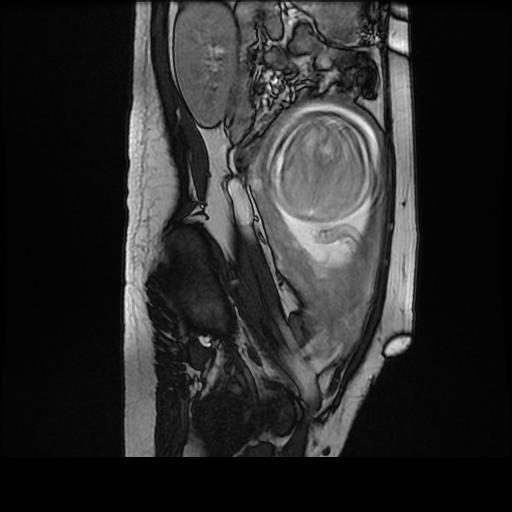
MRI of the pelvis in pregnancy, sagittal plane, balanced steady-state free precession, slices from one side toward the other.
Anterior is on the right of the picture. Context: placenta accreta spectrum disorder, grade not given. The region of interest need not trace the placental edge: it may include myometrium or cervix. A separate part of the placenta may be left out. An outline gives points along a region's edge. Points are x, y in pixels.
Image 1: region of interest for placenta accreta, outline 256,190 252,193 277,267 286,284 307,301 313,344 325,355 346,354 359,333 371,292 378,250 378,207 351,258 336,270 320,273 292,243.
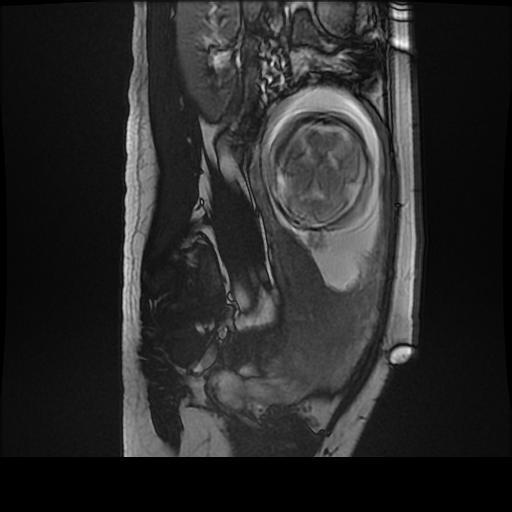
Image 2: region of interest, outline 263,218 280,322 275,350 262,366 319,390 339,388 353,375 389,289 386,234 356,281 334,290 291,237.
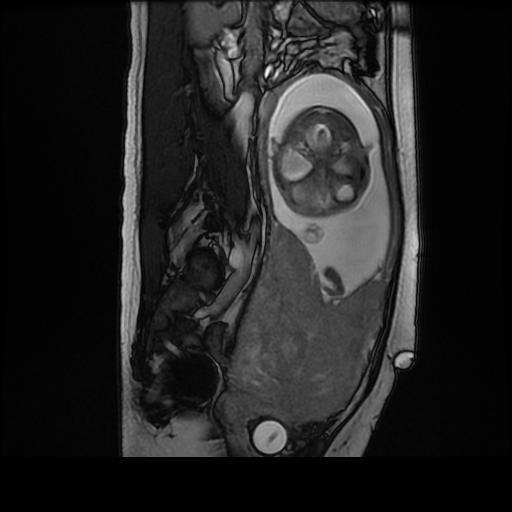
Image 3: region of interest, outline 273,219 238,334 232,387 216,406 215,415 239,430 260,417 295,424 345,407 375,350 384,313 385,271 344,300 318,305 317,275 306,251.
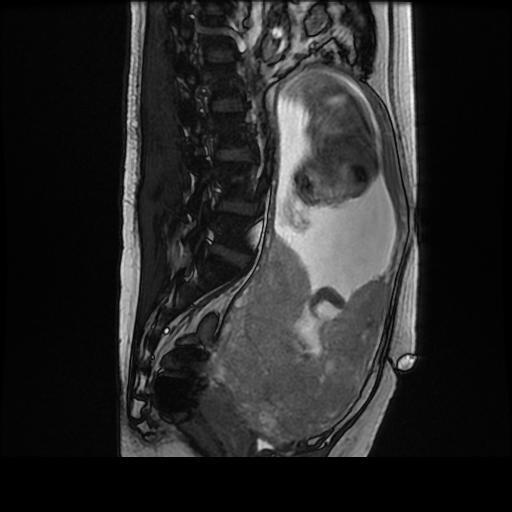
Image 4: region of interest, outline 266,229 248,281 229,302 204,401 205,414 234,451 248,450 253,434 283,447 347,414 367,382 387,318 389,283 372,279 326,325 322,349 306,358 291,336 306,280 282,240.
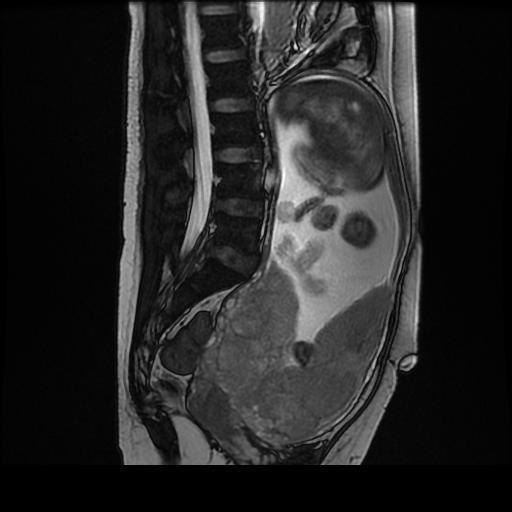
Image 5: region of interest, outline 264,250 217,317 188,399 190,418 214,441 226,443 237,425 276,445 294,445 335,427 356,404 384,343 390,282 318,327 310,355 287,364 294,292.
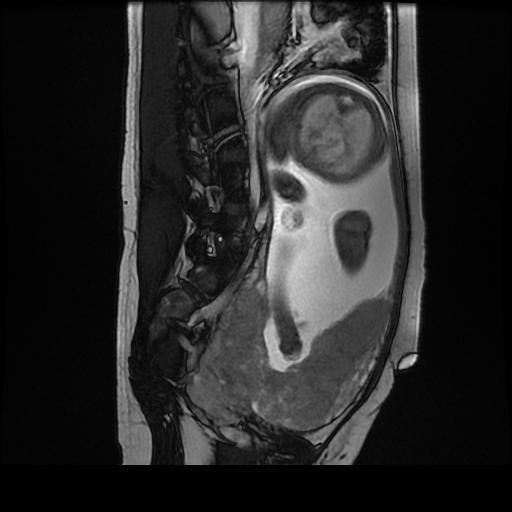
Image 6: region of interest, outline 256,250 250,267 222,307 191,379 190,395 202,414 220,425 237,422 248,412 272,427 315,430 345,413 361,391 385,334 391,300 385,294 364,302 343,321 331,325 292,365 268,366 261,327 270,315 270,306.
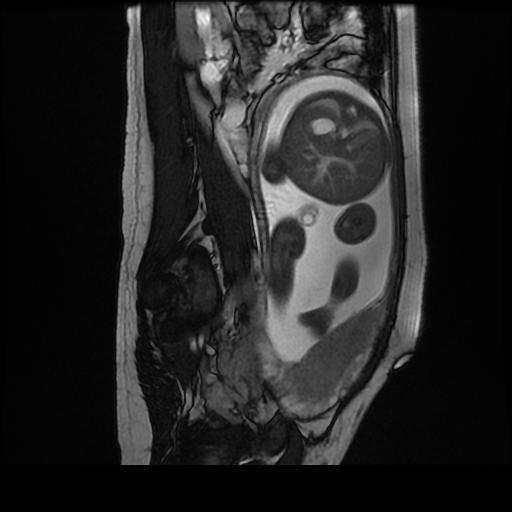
Image 7: region of interest, outline 260,253 253,281 253,340 261,368 286,410 300,422 309,422 327,413 365,368 380,335 390,293 344,322 298,363 285,362 271,351 263,334 265,295.
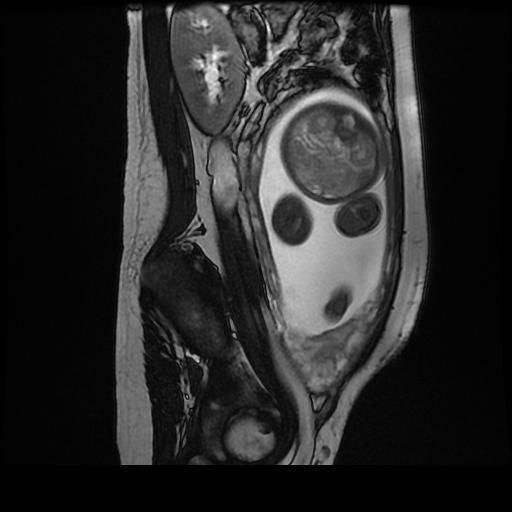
Image 8: region of interest, outline 383,278 350,317 323,333 277,327 314,393 330,391 357,356 380,308.